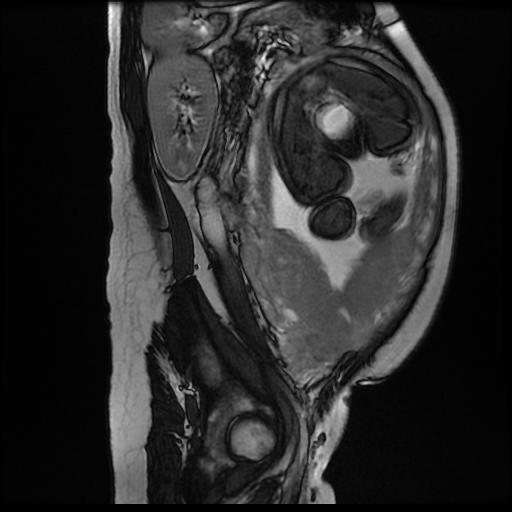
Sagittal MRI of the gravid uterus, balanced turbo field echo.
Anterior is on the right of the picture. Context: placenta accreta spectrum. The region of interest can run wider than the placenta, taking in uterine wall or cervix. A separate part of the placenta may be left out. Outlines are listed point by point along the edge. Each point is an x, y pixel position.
Region of interest for placenta accreta: outline 251,131 236,173 239,205 236,210 224,200 223,217 239,233 246,274 285,365 304,384 360,348 407,297 437,223 440,166 428,145 410,221 361,258 346,286 345,320 319,258 290,235 270,230 266,149 259,132.
The region fills about 8% of the picture.